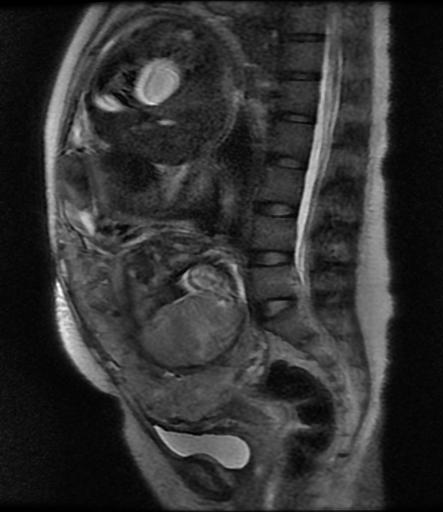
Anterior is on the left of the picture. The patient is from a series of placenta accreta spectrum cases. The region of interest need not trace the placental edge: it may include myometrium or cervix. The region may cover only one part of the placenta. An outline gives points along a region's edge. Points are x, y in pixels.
Sagittal MRI of a pregnant patient, single-shot turbo spin echo.
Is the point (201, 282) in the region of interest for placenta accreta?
No, it is outside.
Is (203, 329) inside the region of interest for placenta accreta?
No, it is outside.
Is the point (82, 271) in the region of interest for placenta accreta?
Yes, it lies within the region.
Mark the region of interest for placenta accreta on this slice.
Region of interest for placenta accreta: outline 60,201 65,221 104,257 110,292 133,345 169,378 205,374 233,359 255,319 267,354 255,395 289,406 285,436 266,441 235,430 178,430 147,416 95,349 61,280 53,225.